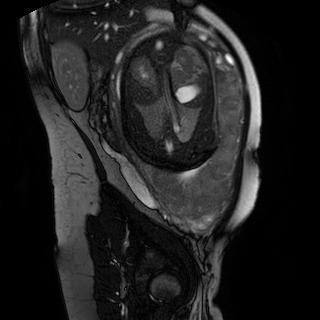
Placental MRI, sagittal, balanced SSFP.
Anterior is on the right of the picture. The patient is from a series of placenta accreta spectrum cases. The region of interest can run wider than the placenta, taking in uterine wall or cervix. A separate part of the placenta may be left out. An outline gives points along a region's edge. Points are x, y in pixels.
- The placental region of interest fills about 7% of the picture.
Placental region of interest: outline (218, 66) (222, 129) (219, 151) (207, 168) (195, 179) (178, 181) (173, 176) (138, 163) (131, 155) (159, 205) (161, 217) (171, 225) (198, 237) (212, 232) (229, 207) (244, 125) (244, 97) (239, 80) (233, 73).